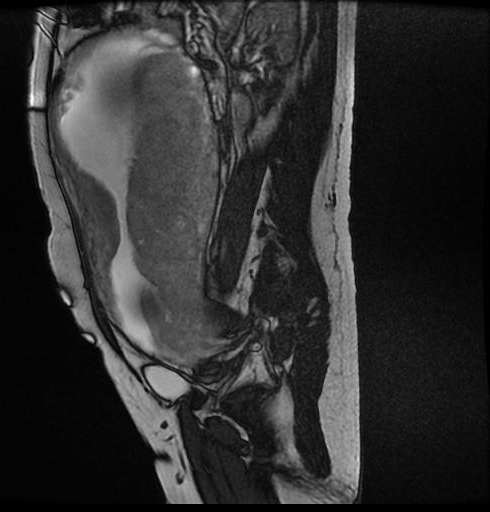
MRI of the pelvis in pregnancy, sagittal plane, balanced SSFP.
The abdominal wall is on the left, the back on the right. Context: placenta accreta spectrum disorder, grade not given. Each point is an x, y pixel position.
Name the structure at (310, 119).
Paraspinal muscle.
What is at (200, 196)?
Placenta.
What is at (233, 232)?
Iliopsoas muscle.
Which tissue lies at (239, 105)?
Maternal bowel.
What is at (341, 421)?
Subcutaneous fat.